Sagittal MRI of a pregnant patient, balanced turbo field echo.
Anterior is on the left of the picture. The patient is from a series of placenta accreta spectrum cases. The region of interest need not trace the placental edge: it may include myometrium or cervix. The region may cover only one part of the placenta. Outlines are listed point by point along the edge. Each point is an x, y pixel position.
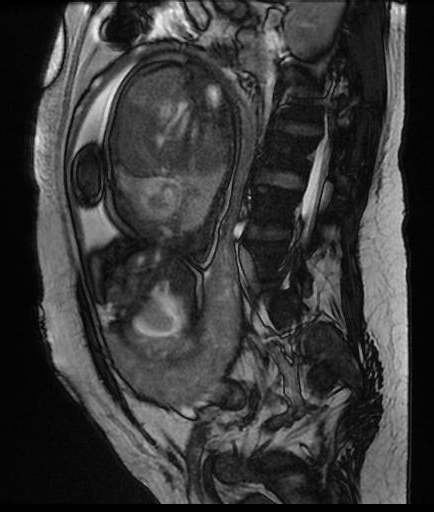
Position of the region of interest for placenta accreta: outline 241,101 253,108 254,138 229,243 234,247 242,315 236,352 221,378 185,402 165,404 137,396 113,361 104,332 138,358 153,363 187,359 203,348 207,289 231,208 243,148 245,117.
At its thickest the region measures about 15% of its long extent.